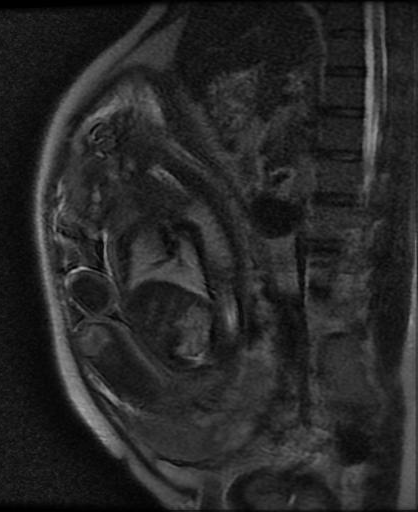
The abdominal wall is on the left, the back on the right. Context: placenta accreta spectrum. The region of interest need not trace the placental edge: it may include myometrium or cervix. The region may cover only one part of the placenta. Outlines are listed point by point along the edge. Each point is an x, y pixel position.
Sagittal MRI of a pregnant patient, single-shot turbo spin echo (ssh-TSE).
Position of the placenta accreta region of interest: outline (252, 361) (277, 361) (274, 370) (279, 394) (257, 438) (222, 460) (182, 462) (153, 444) (109, 406) (104, 396) (147, 421) (177, 429) (206, 427) (228, 406).
- The region spans about 20% of the picture's height.
- At its thickest the region measures about 25% of its long extent.